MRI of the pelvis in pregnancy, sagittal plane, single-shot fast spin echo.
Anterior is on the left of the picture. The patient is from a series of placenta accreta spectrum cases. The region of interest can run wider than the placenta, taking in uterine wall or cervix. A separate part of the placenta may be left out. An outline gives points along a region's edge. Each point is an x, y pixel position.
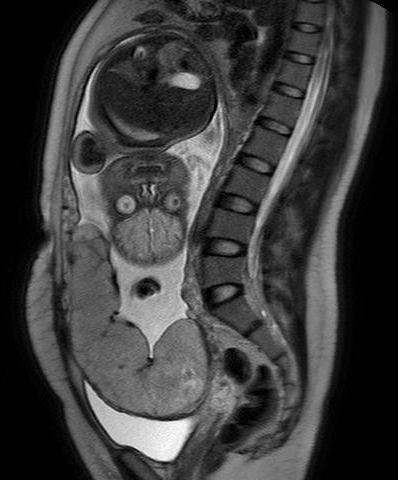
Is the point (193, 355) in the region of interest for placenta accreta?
Yes, it is inside.
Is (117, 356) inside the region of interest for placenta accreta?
Yes, it lies within the region.
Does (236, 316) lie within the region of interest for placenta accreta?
No.
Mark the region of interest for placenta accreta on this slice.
Region of interest for placenta accreta: outline 76,225 97,228 103,236 119,299 110,318 142,335 150,361 154,342 179,321 212,325 221,341 220,371 230,383 230,405 159,420 122,411 98,394 70,350 61,317 62,236.